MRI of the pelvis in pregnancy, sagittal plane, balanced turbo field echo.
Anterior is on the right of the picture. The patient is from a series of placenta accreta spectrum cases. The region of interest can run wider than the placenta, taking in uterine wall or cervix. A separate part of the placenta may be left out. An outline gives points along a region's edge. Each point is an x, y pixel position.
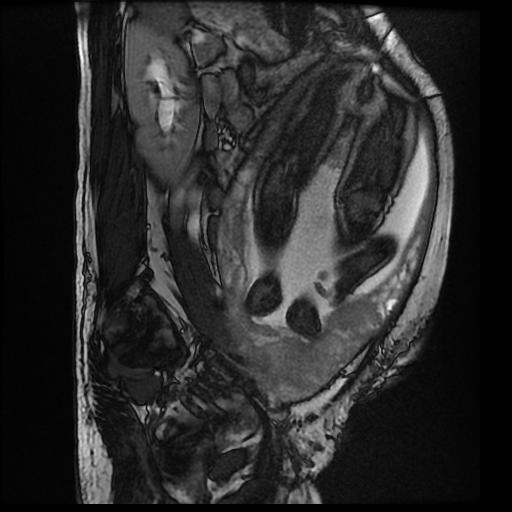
Position of the region of interest for placenta accreta: outline 378,295 357,298 306,340 252,324 232,304 226,309 230,330 254,386 275,402 314,393 369,341 381,316.
The region fills about 3% of the picture.